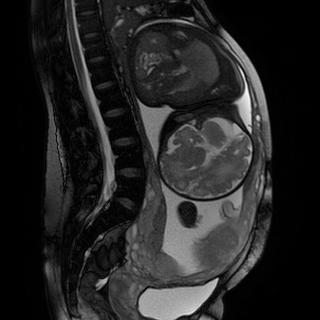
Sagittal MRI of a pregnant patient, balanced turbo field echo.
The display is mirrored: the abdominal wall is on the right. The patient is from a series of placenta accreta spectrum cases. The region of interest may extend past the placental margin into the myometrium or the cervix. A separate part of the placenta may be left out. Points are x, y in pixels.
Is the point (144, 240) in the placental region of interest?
Yes, it lies within the region.
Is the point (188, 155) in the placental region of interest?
No, it lies outside the region.